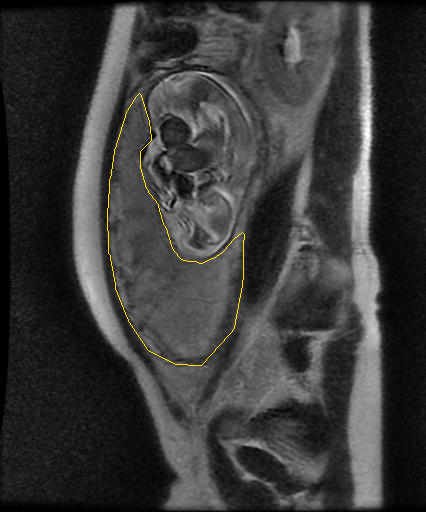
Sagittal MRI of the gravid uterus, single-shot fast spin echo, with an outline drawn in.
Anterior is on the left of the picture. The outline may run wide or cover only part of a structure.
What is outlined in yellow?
The region of interest for placenta accreta. At its thickest the region measures about 35% of its long extent. From top to bottom the region covers roughly 50% of the picture.